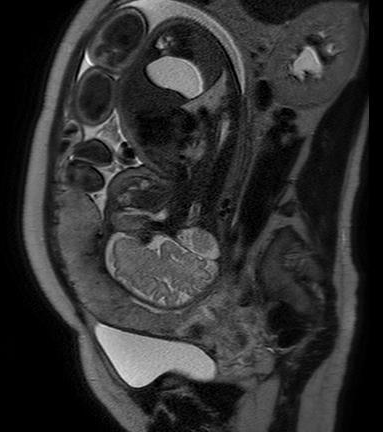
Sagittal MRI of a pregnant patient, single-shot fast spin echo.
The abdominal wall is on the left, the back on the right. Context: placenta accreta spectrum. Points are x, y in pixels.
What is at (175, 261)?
Fetal brain.
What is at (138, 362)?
Maternal bladder.
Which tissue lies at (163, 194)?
Fetal face or neck.
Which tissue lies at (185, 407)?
Pubic bone.
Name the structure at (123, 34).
Fetal limb.